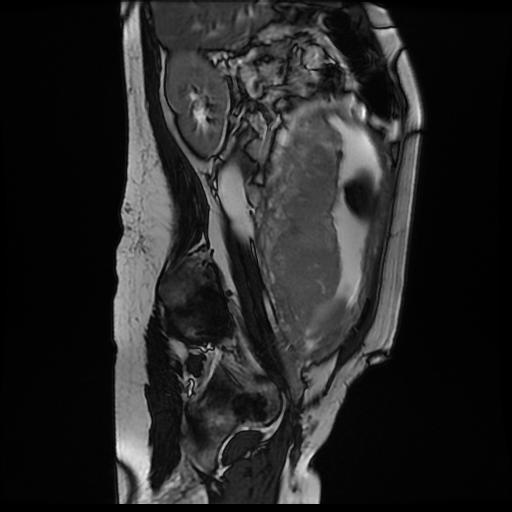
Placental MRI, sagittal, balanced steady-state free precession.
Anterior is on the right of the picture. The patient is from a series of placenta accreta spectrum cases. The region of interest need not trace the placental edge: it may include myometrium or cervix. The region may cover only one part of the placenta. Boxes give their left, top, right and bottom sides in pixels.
The placental region of interest fills about 7% of the picture.
Placental region of interest: box left=258, top=106, right=358, bottom=361.